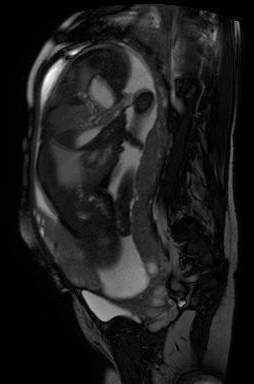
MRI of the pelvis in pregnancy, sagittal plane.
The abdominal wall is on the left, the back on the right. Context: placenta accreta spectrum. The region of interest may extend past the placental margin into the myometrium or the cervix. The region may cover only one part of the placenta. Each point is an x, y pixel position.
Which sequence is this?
Balanced SSFP.
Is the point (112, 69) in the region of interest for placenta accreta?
No.
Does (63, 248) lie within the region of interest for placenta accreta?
Yes, it lies within the region.